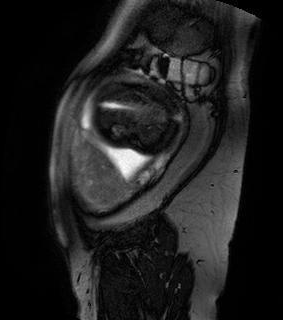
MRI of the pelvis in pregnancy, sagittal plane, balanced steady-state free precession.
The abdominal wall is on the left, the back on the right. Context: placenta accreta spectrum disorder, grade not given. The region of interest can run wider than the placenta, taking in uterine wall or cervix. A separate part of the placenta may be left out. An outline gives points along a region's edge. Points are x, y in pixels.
The placental region of interest spans about 25% of the picture's height.
Placental region of interest: outline (77, 126) (83, 138) (114, 165) (126, 183) (133, 185) (129, 199) (105, 212) (89, 208) (72, 180) (69, 140).